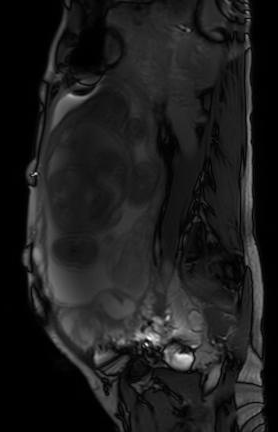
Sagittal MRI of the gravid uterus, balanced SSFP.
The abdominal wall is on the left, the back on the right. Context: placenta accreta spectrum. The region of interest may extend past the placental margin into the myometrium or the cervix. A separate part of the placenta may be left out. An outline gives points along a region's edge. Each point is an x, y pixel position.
- The placental region of interest is at most about 35% as thick as it is long.
- From top to bottom the region covers roughly 30% of the picture.
Position of the placental region of interest: outline 143,217 155,225 152,259 160,278 159,314 145,320 131,340 103,342 88,350 73,345 58,329 52,301 85,307 99,292 112,291 106,270 111,250.